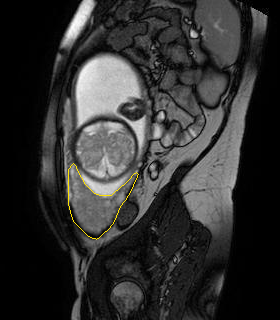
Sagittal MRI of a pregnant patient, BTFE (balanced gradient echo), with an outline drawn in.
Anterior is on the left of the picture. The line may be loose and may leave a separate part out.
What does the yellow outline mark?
The region of interest for placenta accreta. At its thickest the region measures about 50% of its long extent.